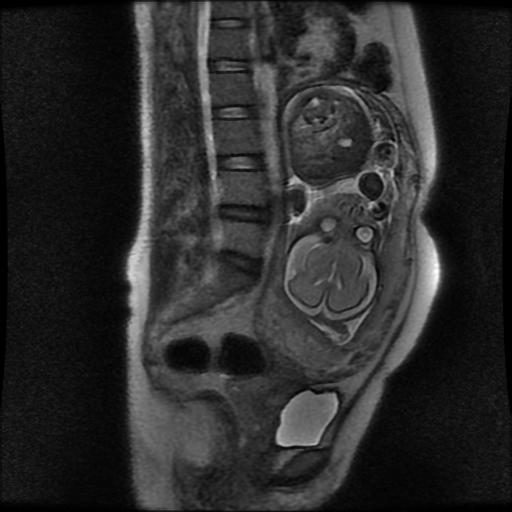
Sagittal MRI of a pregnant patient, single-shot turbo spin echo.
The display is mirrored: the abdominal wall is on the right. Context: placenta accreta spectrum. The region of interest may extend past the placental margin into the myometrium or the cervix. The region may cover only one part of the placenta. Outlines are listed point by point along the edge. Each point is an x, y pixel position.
Placenta accreta region of interest: outline 403,167 378,291 362,330 353,341 331,343 319,339 303,328 290,311 281,290 279,274 285,246 281,220 261,296 260,326 267,347 307,378 332,379 358,372 386,334 408,270 406,217 412,194.
- From top to bottom the region covers roughly 40% of the picture.
- It takes up about 4% of the picture's area.